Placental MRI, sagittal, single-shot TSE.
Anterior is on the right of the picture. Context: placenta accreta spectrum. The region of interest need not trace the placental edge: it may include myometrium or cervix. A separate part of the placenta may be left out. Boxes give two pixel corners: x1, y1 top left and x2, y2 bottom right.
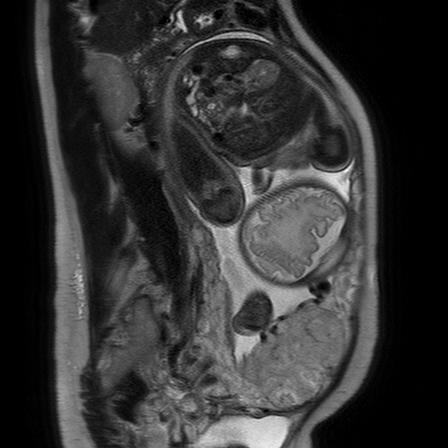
Position of the region of interest for placenta accreta: box x1=240 y1=303 x2=351 y2=409.
The region spans about 25% of the picture's height.